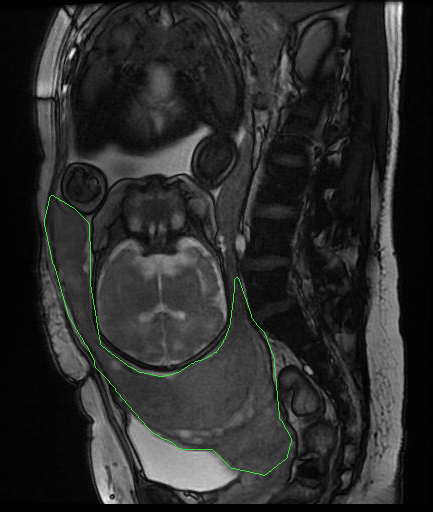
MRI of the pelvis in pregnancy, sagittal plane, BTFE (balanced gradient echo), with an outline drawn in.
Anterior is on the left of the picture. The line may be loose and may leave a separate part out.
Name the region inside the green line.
The placental region of interest. It fills about 9% of the picture.